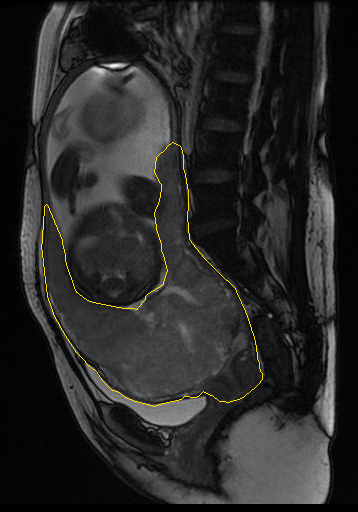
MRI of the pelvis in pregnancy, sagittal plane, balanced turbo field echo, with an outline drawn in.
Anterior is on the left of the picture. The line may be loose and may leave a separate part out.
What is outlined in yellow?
The region of interest for placenta accreta. It takes up about 13% of the picture's area.